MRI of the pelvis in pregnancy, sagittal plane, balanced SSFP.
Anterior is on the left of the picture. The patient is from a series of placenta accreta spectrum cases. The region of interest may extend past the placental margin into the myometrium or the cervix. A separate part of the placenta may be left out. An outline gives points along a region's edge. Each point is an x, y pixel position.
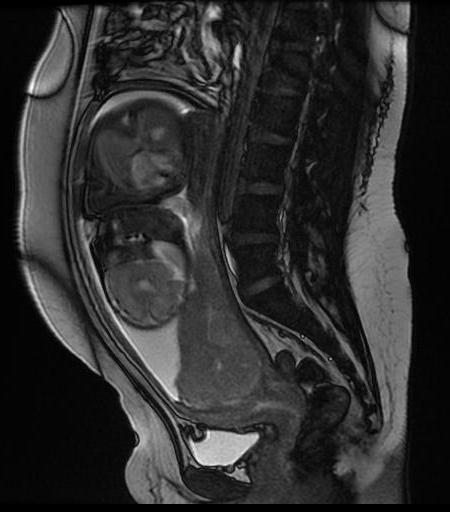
{"region of interest for placenta accreta": "outline 215,227 227,283 273,372 306,394 298,425 219,427 179,414 180,313 195,292 202,235"}
The region spans about 40% of the picture's height.